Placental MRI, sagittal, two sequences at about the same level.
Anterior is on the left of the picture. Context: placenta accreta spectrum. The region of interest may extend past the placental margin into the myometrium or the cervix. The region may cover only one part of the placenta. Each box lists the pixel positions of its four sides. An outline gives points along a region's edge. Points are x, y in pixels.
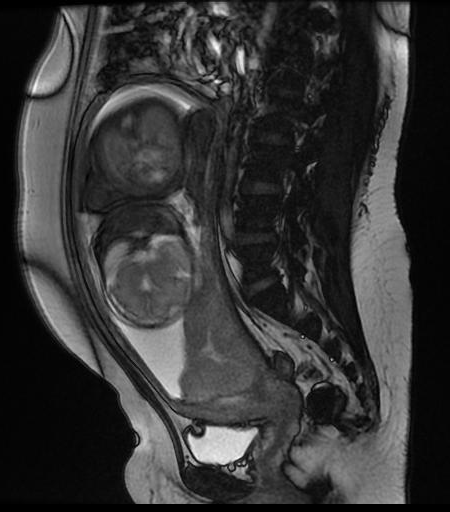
Image 1, balanced turbo field echo: placental region of interest, outline (207, 241) (218, 277) (246, 334) (267, 360) (260, 389) (241, 422) (214, 424) (182, 415) (182, 381) (189, 358) (185, 314) (204, 285) (202, 244).
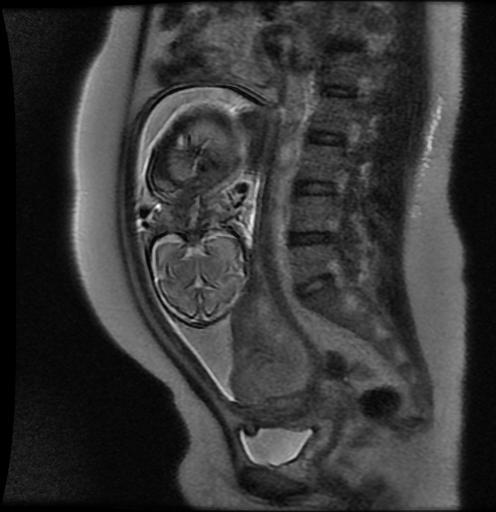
Image 2, single-shot turbo spin echo (ssh-TSE): region of interest, box left=231, top=239, right=320, bottom=424.